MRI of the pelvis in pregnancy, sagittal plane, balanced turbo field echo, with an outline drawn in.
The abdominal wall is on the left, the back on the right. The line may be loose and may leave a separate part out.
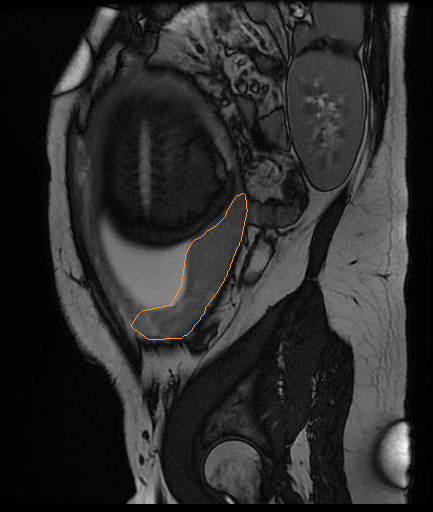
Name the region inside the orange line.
The placenta accreta region of interest. From top to bottom the region covers roughly 30% of the picture. It takes up about 2% of the picture's area.